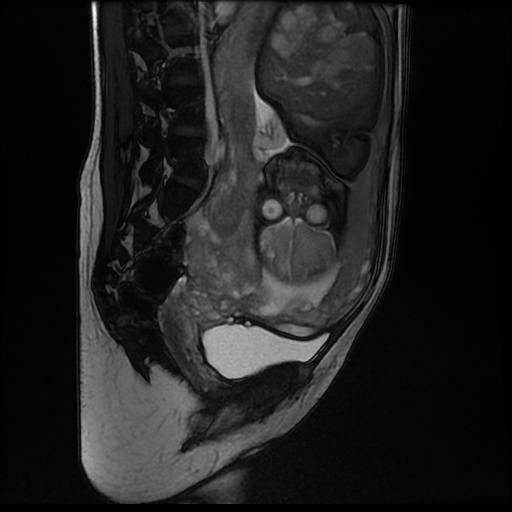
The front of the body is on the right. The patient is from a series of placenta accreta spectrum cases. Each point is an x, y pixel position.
Sagittal MRI of the gravid uterus, BTFE (balanced gradient echo).
Placenta: (235, 45) and (239, 118).
Fetal trunk: (283, 70) and (352, 107).
Fetal face or neck: (275, 172).
Maternal vertebral body: (175, 196).
Subcutaneous fat: (143, 435).